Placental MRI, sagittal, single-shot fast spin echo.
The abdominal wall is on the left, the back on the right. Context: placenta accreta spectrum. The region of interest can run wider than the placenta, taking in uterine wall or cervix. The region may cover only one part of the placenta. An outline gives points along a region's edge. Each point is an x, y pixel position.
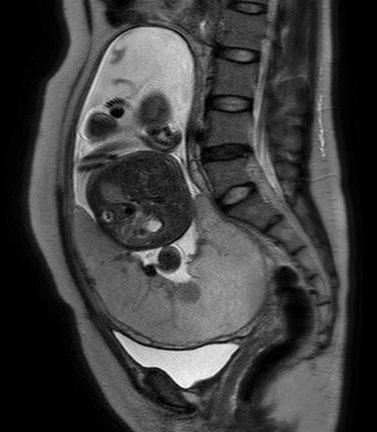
The placental region of interest fills about 11% of the picture.
{"placental region of interest": "outline 207,195 216,213 256,237 270,257 278,333 208,340 193,347 146,345 97,301 73,252 74,210 78,206 140,261 146,278 190,282 187,268 199,240 194,201"}